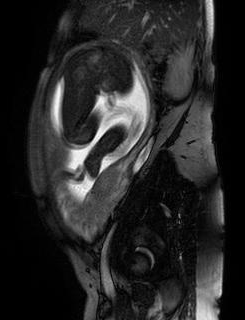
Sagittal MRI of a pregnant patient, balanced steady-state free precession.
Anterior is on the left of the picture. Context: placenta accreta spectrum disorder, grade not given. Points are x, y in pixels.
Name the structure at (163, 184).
Hip bone.
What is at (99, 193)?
Placenta.
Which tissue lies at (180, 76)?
Maternal kidney.
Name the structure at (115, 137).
Fetal limb.
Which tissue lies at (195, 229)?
Gluteal muscle.